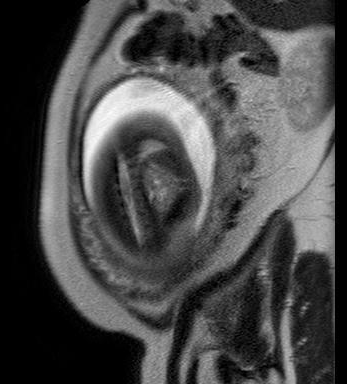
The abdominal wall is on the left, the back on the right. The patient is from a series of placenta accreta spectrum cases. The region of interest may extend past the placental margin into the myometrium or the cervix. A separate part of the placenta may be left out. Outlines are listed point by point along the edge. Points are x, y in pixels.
Placental MRI, sagittal, single-shot TSE.
Position of the region of interest for placenta accreta: outline 171,68 208,82 229,106 242,137 237,180 227,218 197,271 195,251 213,194 216,134 206,112 162,77.
- The region fills about 4% of the picture.
- It spans about 55% of the picture's height.